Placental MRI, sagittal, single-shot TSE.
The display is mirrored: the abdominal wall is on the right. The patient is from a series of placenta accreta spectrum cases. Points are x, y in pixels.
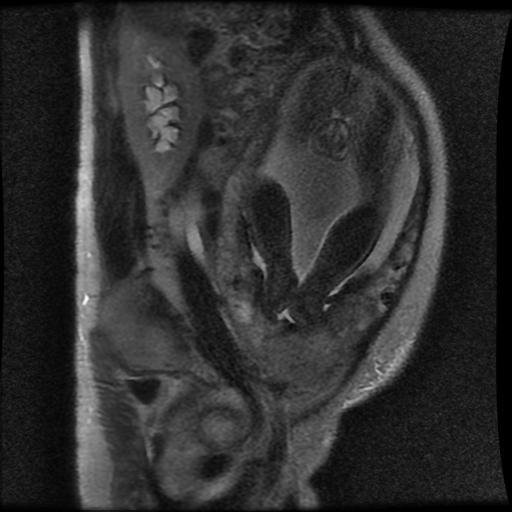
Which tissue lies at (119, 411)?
Gluteal muscle.
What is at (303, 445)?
Hip or thigh muscle.
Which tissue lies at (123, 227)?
Paraspinal muscle.
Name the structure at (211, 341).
Iliopsoas muscle.
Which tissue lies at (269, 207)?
Fetal limb.